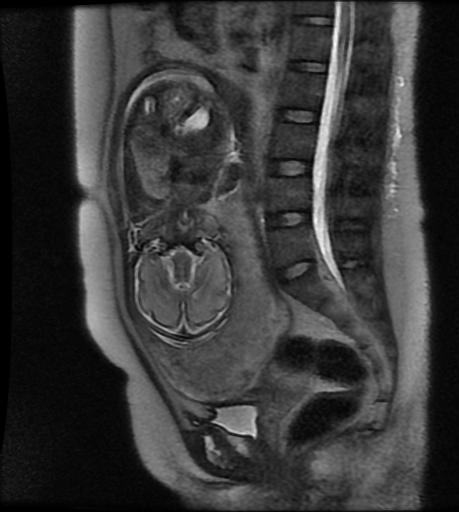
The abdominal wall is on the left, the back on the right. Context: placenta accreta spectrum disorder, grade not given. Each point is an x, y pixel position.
Sagittal MRI of the gravid uterus, single-shot turbo spin echo (ssh-TSE).
Maternal vertebral body: (313, 42).
Subcutaneous fat: (399, 285) and (167, 455).
Rectum or sigmoid colon: (299, 351) and (327, 412).
Cervix: (271, 391).